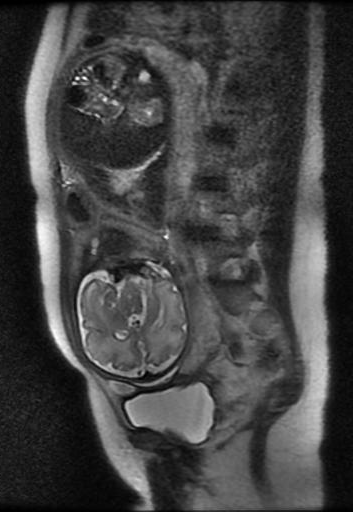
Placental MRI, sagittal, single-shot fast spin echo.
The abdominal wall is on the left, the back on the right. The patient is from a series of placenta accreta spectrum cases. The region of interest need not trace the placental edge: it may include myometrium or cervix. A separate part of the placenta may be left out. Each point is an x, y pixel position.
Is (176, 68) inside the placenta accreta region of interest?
Yes, it lies within the region.
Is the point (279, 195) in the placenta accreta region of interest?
No, it is outside.